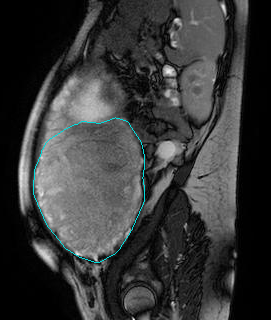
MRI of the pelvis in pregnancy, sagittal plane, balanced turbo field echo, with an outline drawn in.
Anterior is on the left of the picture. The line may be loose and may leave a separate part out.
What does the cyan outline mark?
The placental region of interest. It spans about 45% of the picture's height. It takes up about 13% of the picture's area.